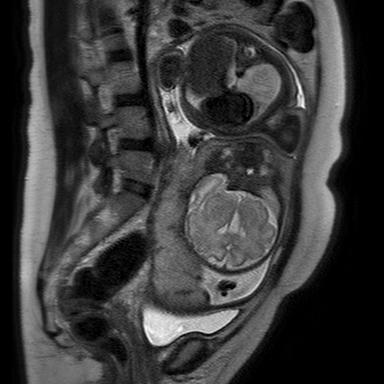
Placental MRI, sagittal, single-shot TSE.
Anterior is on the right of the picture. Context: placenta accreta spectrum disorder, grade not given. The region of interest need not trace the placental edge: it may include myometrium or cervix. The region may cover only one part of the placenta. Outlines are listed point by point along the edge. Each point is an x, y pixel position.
The placental region of interest spans about 45% of the picture's height.
{"placental region of interest": "outline 177,144 171,147 147,218 152,255 148,300 162,310 197,313 203,312 210,300 208,293 197,289 201,270 198,261 180,240 177,228 186,195 190,158 186,149"}